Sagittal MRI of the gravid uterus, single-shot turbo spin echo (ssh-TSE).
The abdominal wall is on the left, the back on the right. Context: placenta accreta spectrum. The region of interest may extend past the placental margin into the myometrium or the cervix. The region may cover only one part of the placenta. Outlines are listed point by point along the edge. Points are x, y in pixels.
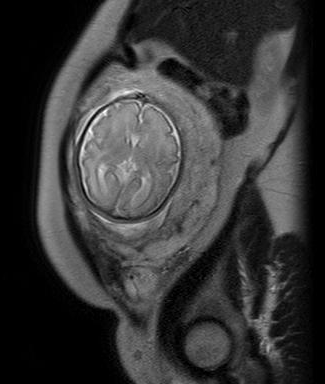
The placenta accreta region of interest takes up about 7% of the picture's area. At its thickest the region measures about 20% of its long extent.
{"placenta accreta region of interest": "outline (145, 71) (163, 83) (181, 85) (204, 104) (214, 119) (222, 150) (205, 221) (164, 268) (127, 264) (100, 237) (96, 223) (129, 237) (158, 228) (186, 171) (185, 138) (176, 118) (145, 89)"}